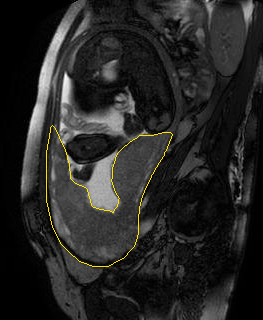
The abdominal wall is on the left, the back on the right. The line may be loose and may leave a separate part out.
MRI of the pelvis in pregnancy, sagittal plane, balanced steady-state free precession, with an outline drawn in.
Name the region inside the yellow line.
The placenta accreta region of interest. It spans about 45% of the picture's height. It fills about 10% of the picture.